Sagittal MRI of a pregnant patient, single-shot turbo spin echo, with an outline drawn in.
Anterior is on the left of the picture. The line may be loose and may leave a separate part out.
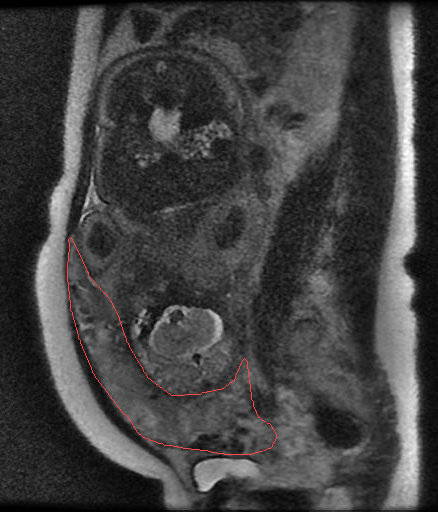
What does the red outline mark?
The region of interest for placenta accreta. It spans about 40% of the picture's height. It takes up about 6% of the picture's area.